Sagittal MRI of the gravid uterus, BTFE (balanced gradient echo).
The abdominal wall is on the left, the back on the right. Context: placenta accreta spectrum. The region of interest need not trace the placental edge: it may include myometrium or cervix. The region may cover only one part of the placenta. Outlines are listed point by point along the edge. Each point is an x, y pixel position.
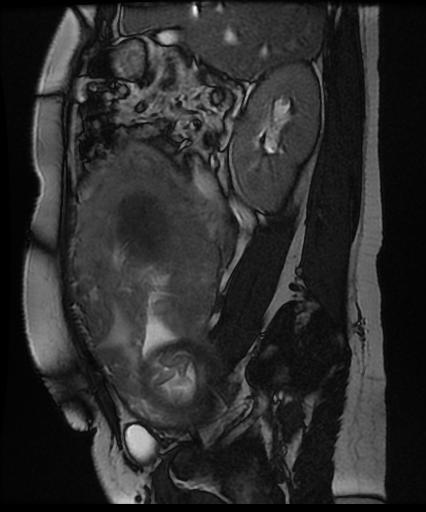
The region of interest for placenta accreta takes up about 13% of the picture's area.
Position of the region of interest for placenta accreta: outline (141, 147) (197, 189) (234, 234) (205, 341) (172, 328) (145, 301) (143, 390) (157, 402) (184, 407) (207, 387) (208, 406) (198, 422) (182, 425) (147, 421) (121, 404) (73, 307) (70, 224) (83, 192) (113, 151).